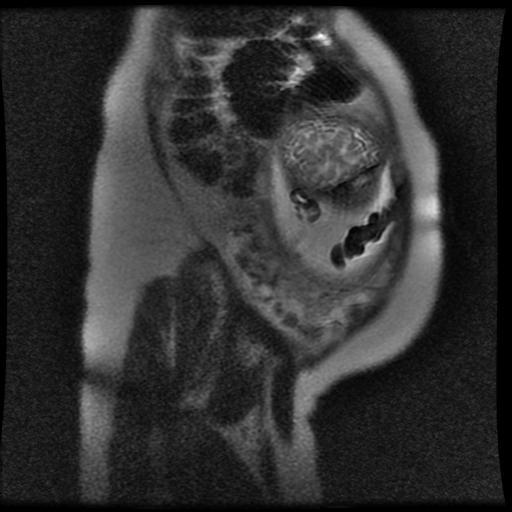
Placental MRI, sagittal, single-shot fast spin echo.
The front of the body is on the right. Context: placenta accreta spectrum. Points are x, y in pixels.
Maternal bowel: (255, 65) and (330, 82).
Subcutaneous fat: (163, 224).
Amniotic fluid: (315, 239).
Placenta: (375, 281) and (310, 315).
Gluteal muscle: (148, 400).
Hip or thigh muscle: (203, 458).